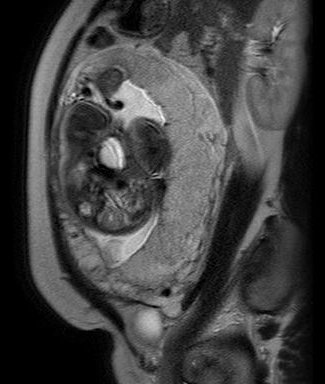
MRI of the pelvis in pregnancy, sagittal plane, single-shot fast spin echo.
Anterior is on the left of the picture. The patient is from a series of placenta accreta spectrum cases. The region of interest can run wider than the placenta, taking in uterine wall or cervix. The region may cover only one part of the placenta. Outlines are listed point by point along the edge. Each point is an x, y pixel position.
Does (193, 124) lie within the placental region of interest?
Yes, it lies within the region.
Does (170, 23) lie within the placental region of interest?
No, it is outside.
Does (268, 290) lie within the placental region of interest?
No.
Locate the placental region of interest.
Placental region of interest: outline (119, 48) (146, 52) (191, 73) (206, 87) (222, 121) (226, 155) (204, 266) (170, 308) (101, 292) (103, 272) (126, 261) (151, 233) (171, 168) (166, 120) (128, 63) (93, 58) (91, 65) (85, 65) (92, 56).